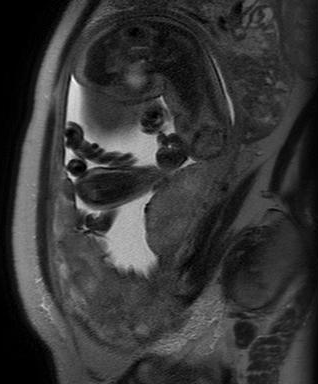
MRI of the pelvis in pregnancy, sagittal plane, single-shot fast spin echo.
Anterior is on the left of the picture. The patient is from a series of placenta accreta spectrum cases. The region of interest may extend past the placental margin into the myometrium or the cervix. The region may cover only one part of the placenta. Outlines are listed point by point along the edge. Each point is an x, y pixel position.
Measurements: The placenta accreta region of interest takes up about 12% of the picture's area. From top to bottom the region covers roughly 50% of the picture.
Placenta accreta region of interest: outline (231, 156) (220, 185) (193, 224) (174, 328) (155, 344) (142, 346) (117, 347) (98, 337) (56, 290) (51, 224) (62, 177) (69, 179) (85, 239) (107, 268) (125, 279) (147, 283) (160, 265) (146, 223) (151, 200) (180, 171).